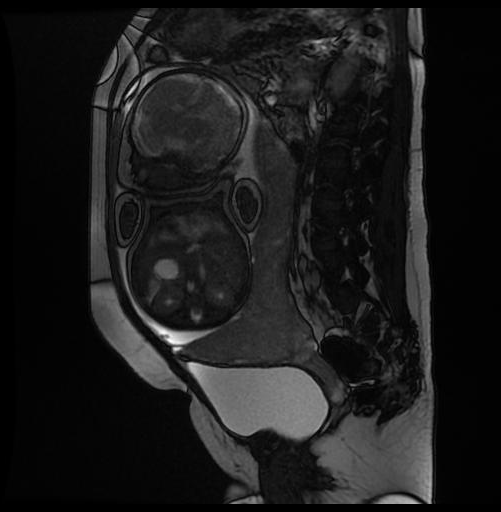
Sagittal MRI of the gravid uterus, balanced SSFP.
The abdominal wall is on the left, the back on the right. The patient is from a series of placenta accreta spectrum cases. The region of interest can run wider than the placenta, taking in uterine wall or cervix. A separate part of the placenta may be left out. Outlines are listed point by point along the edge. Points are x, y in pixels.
{"placenta accreta region of interest": "outline (262, 116) (280, 132) (295, 159) (289, 240) (291, 288) (315, 333) (318, 353) (336, 373) (335, 386) (288, 365) (229, 366) (200, 361) (185, 354) (182, 346) (232, 321) (242, 312) (252, 290) (254, 238) (267, 207) (266, 188) (257, 165) (257, 127)"}
From top to bottom the region covers roughly 55% of the picture. It fills about 5% of the picture.